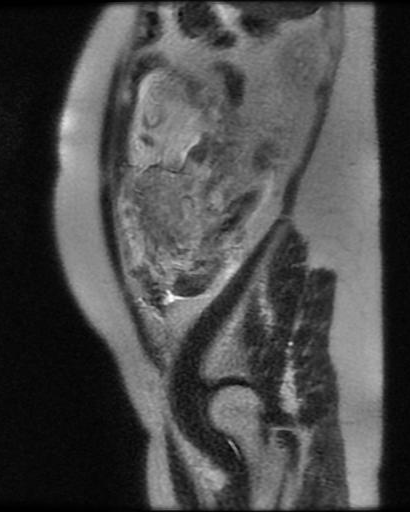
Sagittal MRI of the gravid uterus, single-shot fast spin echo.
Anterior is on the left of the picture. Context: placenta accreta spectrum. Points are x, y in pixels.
Maternal liver: (297, 66).
Subcutaneous fat: (339, 157) and (324, 216).
Placenta: (150, 223).
Gluteal muscle: (292, 290).
Femoral head: (216, 444).